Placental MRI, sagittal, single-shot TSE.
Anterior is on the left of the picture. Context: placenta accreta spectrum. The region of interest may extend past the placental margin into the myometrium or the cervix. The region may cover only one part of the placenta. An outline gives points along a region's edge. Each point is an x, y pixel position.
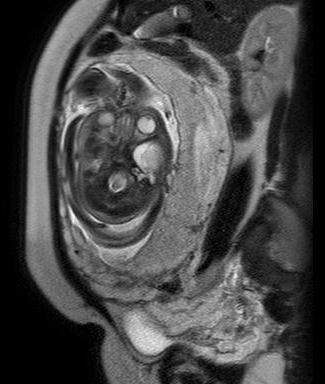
{"placental region of interest": "outline (130, 51) (169, 59) (215, 93) (232, 159) (202, 241) (197, 285) (178, 296) (138, 302) (97, 297) (70, 258) (65, 233) (69, 225) (97, 256) (118, 266) (144, 248) (169, 203) (181, 142) (178, 114) (170, 97) (150, 77) (110, 57)"}
From top to bottom the region covers roughly 65% of the picture. It takes up about 13% of the picture's area.